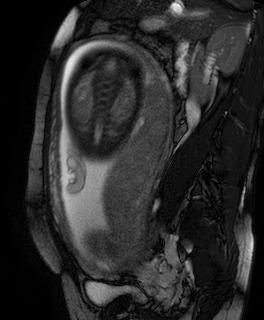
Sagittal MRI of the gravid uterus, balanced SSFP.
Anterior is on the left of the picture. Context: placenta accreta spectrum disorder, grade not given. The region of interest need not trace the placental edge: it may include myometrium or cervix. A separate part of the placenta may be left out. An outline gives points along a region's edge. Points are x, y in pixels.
Region of interest for placenta accreta: outline 164,74 170,83 171,142 166,168 149,200 151,253 138,271 116,272 118,249 103,207 103,190 132,137 146,90 154,78.
- At its thickest the region measures about 25% of its long extent.
- It takes up about 9% of the picture's area.